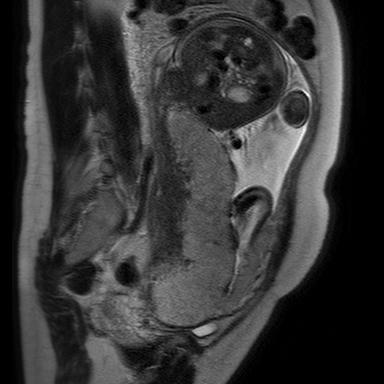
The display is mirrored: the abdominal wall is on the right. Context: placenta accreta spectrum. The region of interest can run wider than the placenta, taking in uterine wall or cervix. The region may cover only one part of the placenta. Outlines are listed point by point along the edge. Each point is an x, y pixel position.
Sagittal MRI of a pregnant patient, single-shot TSE.
Placenta accreta region of interest: outline 168,112 150,112 159,169 148,208 154,255 138,297 142,311 154,322 175,328 237,311 265,273 279,223 271,217 248,246 227,298 222,291 233,263 226,222 233,181 229,157 206,125.
Measurements: The region fills about 12% of the picture. From top to bottom the region covers roughly 55% of the picture.